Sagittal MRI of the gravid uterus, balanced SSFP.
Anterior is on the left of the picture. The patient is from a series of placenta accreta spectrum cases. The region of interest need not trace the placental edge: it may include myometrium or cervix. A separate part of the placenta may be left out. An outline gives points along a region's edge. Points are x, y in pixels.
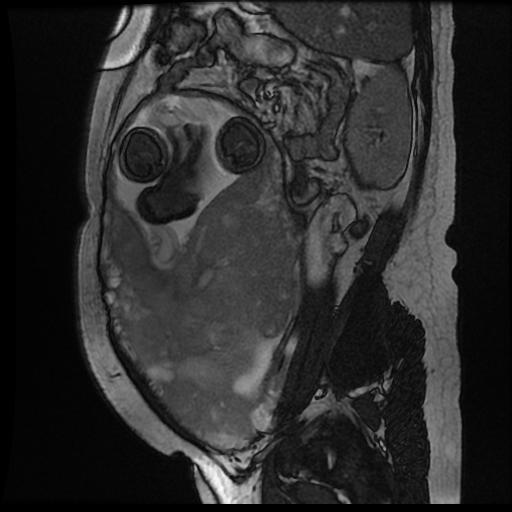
Placental region of interest: outline 273,146 284,166 282,196 303,246 303,298 263,437 222,452 183,434 133,363 109,315 100,239 113,196 154,260 176,262 202,212.
The region fills about 15% of the picture.